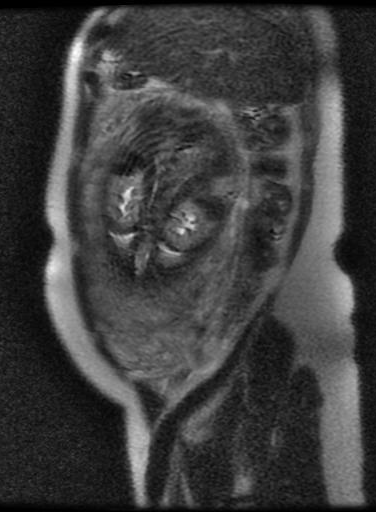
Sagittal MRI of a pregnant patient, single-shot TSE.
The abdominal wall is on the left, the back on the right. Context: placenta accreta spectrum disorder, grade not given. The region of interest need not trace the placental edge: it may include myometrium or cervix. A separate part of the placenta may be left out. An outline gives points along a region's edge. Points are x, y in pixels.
Position of the placenta accreta region of interest: outline (97, 160) (99, 235) (107, 264) (124, 282) (188, 282) (218, 256) (239, 219) (239, 252) (228, 293) (185, 358) (168, 373) (141, 371) (108, 343) (95, 318) (84, 285) (81, 220).
- The region spans about 40% of the picture's height.
- It takes up about 7% of the picture's area.